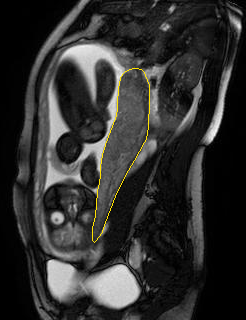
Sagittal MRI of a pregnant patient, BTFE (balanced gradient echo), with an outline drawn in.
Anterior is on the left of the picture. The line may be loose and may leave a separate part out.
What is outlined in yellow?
The region of interest for placenta accreta. It fills about 5% of the picture. It is at most about 20% as thick as it is long.